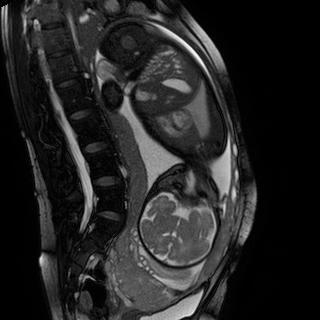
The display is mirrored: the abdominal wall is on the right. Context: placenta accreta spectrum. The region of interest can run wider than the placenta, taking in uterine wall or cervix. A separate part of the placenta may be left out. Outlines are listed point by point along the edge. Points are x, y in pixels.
Sagittal MRI of the gravid uterus, balanced SSFP.
The placental region of interest takes up about 7% of the picture's area.
Position of the placental region of interest: outline 113,111 105,111 104,115 127,168 127,198 124,229 107,254 104,267 110,290 108,316 134,319 140,314 170,305 214,273 226,252 237,218 231,199 227,198 226,220 193,286 187,290 175,291 149,277 134,256 129,234 129,225 138,215 144,197 145,169 126,119.